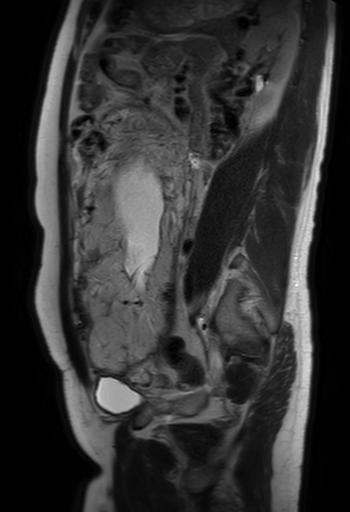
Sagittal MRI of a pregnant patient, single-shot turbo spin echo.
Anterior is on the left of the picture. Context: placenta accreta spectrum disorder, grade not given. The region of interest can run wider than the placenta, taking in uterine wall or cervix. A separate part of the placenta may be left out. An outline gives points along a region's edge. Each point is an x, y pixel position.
Position of the placental region of interest: outline (99, 175) (111, 182) (121, 262) (126, 278) (140, 294) (159, 250) (172, 196) (178, 230) (167, 327) (150, 362) (122, 374) (109, 374) (90, 364) (74, 288) (77, 222).
The region takes up about 7% of the picture's area. From top to bottom the region covers roughly 40% of the picture.